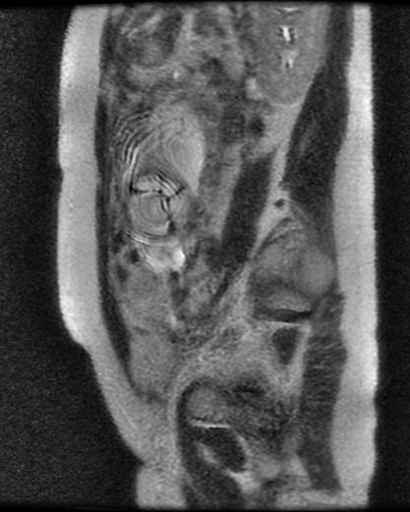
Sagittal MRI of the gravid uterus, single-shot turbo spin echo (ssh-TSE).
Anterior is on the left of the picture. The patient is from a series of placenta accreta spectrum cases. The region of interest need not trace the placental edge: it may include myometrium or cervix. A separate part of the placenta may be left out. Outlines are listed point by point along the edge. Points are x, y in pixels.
The placental region of interest fills about 2% of the picture. From top to bottom the region covers roughly 15% of the picture.
Position of the placental region of interest: outline (197, 248) (211, 268) (215, 297) (207, 323) (175, 334) (145, 315) (123, 293) (121, 281) (129, 268) (143, 264) (162, 276).